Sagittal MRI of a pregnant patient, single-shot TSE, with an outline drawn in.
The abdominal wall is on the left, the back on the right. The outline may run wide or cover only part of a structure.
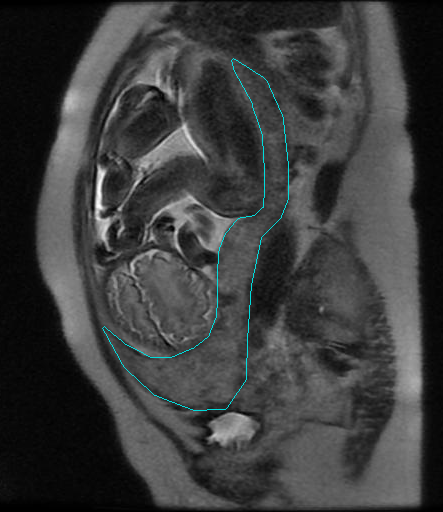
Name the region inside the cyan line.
The placental region of interest. It spans about 70% of the picture's height.